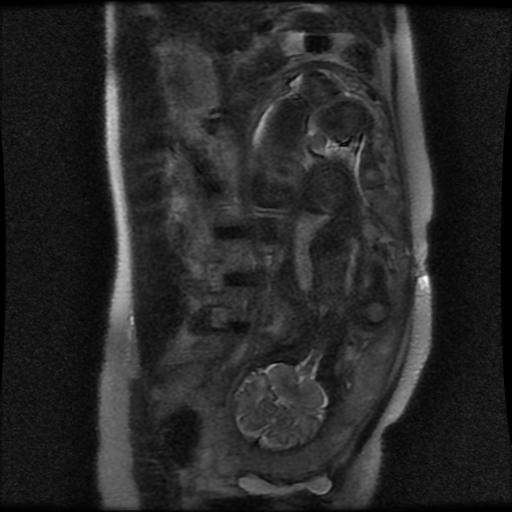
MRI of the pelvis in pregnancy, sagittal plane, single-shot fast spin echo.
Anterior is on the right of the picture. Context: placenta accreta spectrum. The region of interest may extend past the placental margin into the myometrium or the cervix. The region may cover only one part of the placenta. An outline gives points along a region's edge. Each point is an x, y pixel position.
The placenta accreta region of interest spans about 70% of the picture's height. It fills about 4% of the picture.
Placenta accreta region of interest: outline 379,125 364,155 363,180 395,257 398,306 393,321 367,352 344,419 330,436 305,453 265,456 226,434 239,458 261,475 293,475 317,467 338,452 372,404 403,328 411,283 407,209 399,159 386,129.